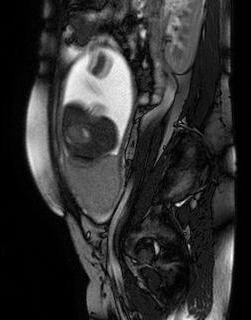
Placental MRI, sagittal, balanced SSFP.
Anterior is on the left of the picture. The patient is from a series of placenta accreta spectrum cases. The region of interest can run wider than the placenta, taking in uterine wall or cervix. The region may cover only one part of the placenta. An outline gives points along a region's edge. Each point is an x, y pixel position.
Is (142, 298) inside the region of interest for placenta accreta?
No, it is outside.
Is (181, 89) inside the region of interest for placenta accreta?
No, it lies outside the region.
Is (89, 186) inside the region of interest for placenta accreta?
Yes, it lies within the region.
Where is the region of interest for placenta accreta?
Region of interest for placenta accreta: outline 111,155 123,155 125,184 104,223 95,222 81,208 59,164 66,160 70,166 90,169.